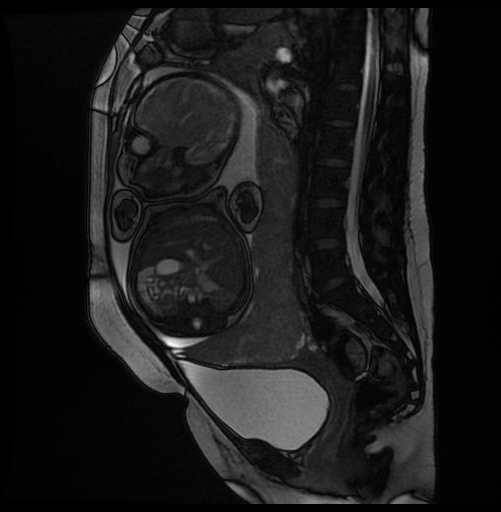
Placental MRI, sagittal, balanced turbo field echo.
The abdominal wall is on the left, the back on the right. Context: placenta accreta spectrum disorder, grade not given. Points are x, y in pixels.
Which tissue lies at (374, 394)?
Rectum or sigmoid colon.
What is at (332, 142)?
Maternal vertebral body.
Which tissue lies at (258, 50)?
Maternal bowel.
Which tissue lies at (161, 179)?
Fetal face or neck.
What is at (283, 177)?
Placenta.